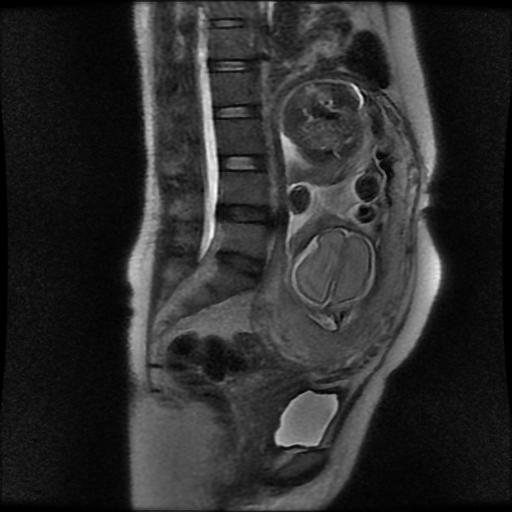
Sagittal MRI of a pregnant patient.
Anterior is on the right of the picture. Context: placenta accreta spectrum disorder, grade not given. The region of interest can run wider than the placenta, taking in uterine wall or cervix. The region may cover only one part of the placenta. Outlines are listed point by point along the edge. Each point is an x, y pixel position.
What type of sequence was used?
Single-shot turbo spin echo.
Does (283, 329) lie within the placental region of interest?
Yes, it lies within the region.
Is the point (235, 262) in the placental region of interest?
No, it is outside.
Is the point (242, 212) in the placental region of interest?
No.
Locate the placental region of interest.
Placental region of interest: outline (395, 133) (399, 164) (395, 168) (392, 208) (385, 225) (378, 285) (361, 312) (348, 324) (332, 330) (317, 328) (304, 316) (290, 292) (279, 232) (275, 254) (257, 289) (251, 310) (251, 323) (259, 334) (269, 368) (253, 377) (236, 380) (232, 392) (241, 399) (263, 403) (287, 391) (341, 377) (359, 365) (390, 325) (411, 270) (409, 215) (418, 178) (413, 156) (403, 138).